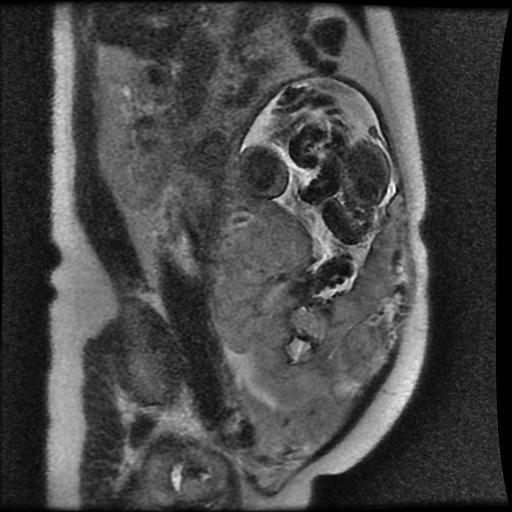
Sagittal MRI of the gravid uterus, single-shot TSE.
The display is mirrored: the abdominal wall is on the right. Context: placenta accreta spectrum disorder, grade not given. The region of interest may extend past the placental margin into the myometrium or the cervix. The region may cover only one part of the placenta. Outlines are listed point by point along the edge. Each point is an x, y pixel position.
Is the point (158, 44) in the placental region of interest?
No, it lies outside the region.
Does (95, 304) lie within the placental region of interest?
No, it is outside.
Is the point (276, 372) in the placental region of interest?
Yes, it lies within the region.
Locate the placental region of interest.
Placental region of interest: outline 232,155 217,210 213,310 229,381 266,447 290,452 317,445 380,366 405,302 410,221 403,193 353,283 326,303 296,301 308,270 304,239 274,207 240,188.